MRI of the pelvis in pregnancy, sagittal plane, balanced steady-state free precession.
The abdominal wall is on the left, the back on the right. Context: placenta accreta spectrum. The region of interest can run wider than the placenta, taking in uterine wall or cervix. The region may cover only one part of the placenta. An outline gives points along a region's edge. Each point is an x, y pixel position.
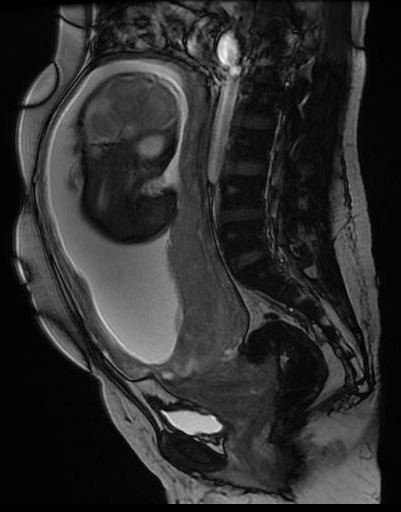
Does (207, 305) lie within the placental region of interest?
Yes, it lies within the region.
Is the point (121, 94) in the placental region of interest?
No, it lies outside the region.
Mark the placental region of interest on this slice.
Placental region of interest: outline 191,72 205,86 200,143 206,168 207,214 221,260 246,307 247,330 240,336 234,365 277,364 273,397 251,418 197,404 173,393 153,375 133,379 125,374 91,338 70,282 71,274 85,290 96,319 125,354 144,363 165,362 170,357 184,322 181,290 172,263 172,234 179,218.